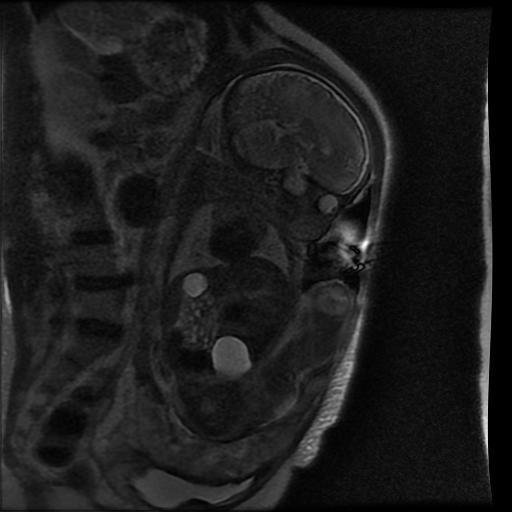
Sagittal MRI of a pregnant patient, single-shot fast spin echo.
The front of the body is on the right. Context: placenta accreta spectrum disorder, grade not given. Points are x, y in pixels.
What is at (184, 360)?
Fetal trunk.
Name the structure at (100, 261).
Maternal vertebral body.
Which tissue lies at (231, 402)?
Fetal limb.